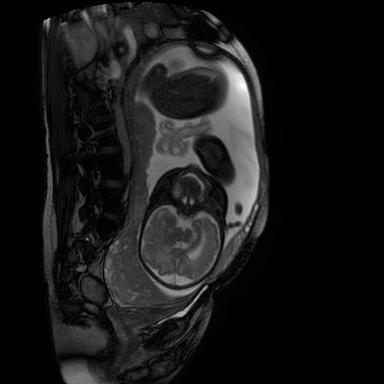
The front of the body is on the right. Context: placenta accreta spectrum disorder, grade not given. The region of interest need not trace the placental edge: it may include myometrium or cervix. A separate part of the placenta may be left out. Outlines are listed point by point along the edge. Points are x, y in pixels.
Sagittal MRI of the gravid uterus, BTFE (balanced gradient echo).
{"placental region of interest": "outline 132,103 124,107 134,162 128,208 109,246 104,270 113,299 106,309 114,323 129,331 181,309 193,294 167,298 146,278 138,261 134,241 146,197 145,164 153,142 153,119"}
The region takes up about 4% of the picture's area.